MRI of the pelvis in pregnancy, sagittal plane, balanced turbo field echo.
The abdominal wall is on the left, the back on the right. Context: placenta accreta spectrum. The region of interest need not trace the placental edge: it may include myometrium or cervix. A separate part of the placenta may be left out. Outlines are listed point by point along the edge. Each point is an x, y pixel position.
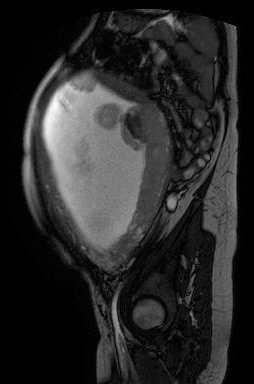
- At its thickest the placental region of interest measures about 15% of its long extent.
Position of the placental region of interest: outline 145,102 159,105 173,140 171,169 151,226 124,261 114,270 106,269 85,255 92,248 111,250 122,242 131,223 144,173 146,139 141,109.